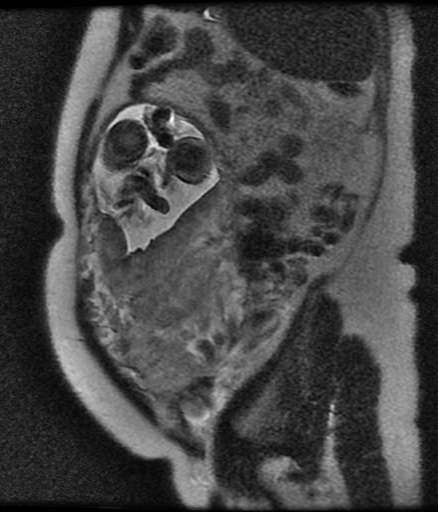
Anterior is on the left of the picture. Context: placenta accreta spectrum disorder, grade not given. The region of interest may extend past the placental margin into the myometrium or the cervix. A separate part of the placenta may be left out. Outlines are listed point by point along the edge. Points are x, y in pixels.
MRI of the pelvis in pregnancy, sagittal plane, single-shot fast spin echo.
- From top to bottom the placenta accreta region of interest covers roughly 45% of the picture.
- It takes up about 10% of the picture's area.
Position of the placenta accreta region of interest: outline (226, 170) (238, 196) (235, 252) (251, 294) (248, 319) (210, 371) (174, 392) (155, 391) (114, 363) (85, 302) (82, 212) (91, 195) (97, 215) (120, 235) (120, 256) (133, 255) (211, 194).